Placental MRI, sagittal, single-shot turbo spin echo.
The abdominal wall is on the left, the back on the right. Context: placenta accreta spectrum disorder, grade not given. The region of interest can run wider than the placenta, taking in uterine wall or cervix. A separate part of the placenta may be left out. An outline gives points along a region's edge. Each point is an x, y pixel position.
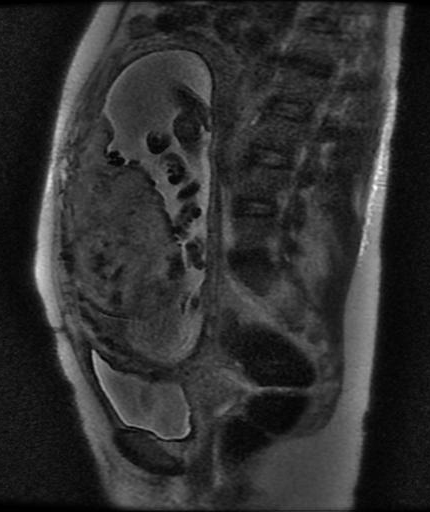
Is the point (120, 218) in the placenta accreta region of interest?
Yes, it lies within the region.
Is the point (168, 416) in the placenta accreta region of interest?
No, it is outside.
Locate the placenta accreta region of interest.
Placenta accreta region of interest: outline 93,104 111,122 107,159 144,170 176,233 184,266 178,295 150,316 98,309 72,290 66,270 60,171 76,118.